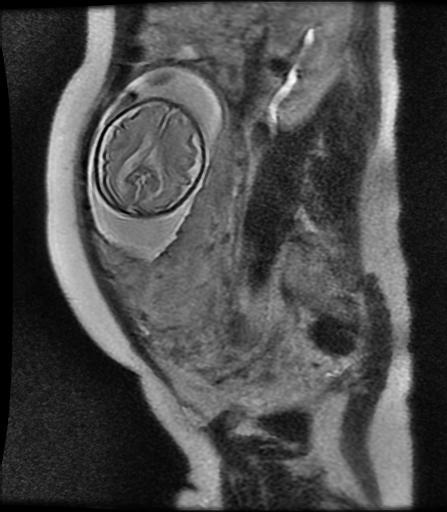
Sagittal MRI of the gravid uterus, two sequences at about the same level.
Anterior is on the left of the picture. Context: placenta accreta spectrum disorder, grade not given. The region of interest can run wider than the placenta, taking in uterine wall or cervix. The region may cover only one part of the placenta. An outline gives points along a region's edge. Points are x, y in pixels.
Image 1, single-shot turbo spin echo: placental region of interest, outline 229,106 241,177 232,242 233,334 208,359 169,359 143,341 99,253 97,234 135,259 166,252 196,203.
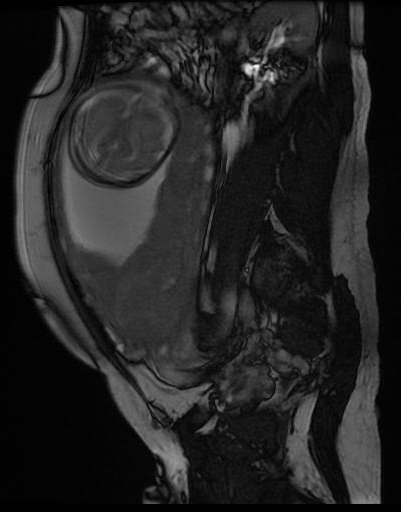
Image 2, balanced steady-state free precession: region of interest, outline 174,92 200,106 214,125 213,210 191,319 163,353 131,358 84,296 69,263 69,237 111,264 122,264 145,242 183,124.